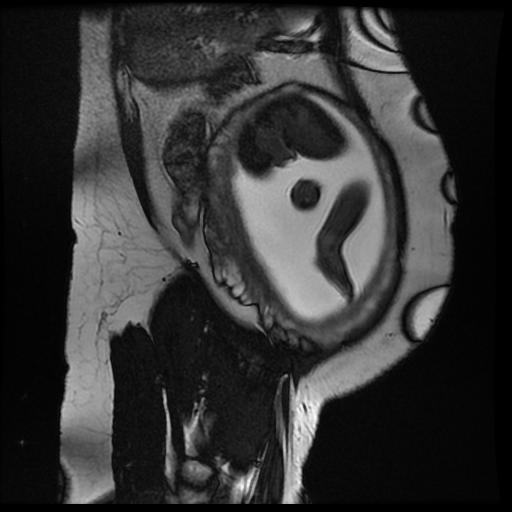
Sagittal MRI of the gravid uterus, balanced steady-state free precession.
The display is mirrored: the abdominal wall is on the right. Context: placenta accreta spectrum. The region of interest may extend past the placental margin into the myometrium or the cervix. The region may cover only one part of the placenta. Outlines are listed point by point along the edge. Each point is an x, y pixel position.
The region of interest for placenta accreta spans about 45% of the picture's height. It fills about 4% of the picture.
{"region of interest for placenta accreta": "outline 226,121 213,140 207,189 219,247 251,304 277,330 298,339 341,341 364,329 390,282 397,213 390,166 376,141 353,123 378,166 386,219 383,266 371,287 352,303 317,320 302,320 289,309 252,244 232,184"}